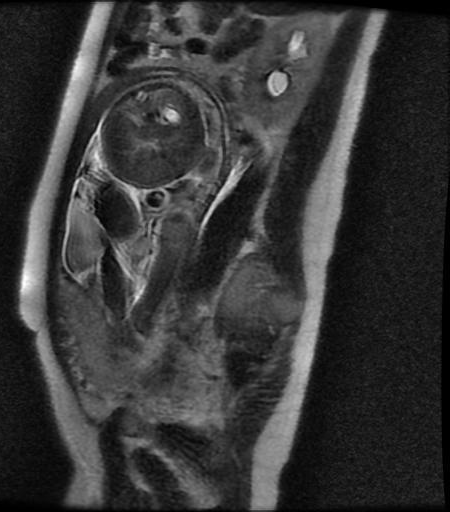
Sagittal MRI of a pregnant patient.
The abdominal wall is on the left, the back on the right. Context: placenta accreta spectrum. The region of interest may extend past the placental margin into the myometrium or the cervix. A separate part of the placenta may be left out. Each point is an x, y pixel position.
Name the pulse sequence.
Single-shot turbo spin echo.
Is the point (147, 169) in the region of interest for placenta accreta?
No.
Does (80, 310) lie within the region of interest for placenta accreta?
Yes.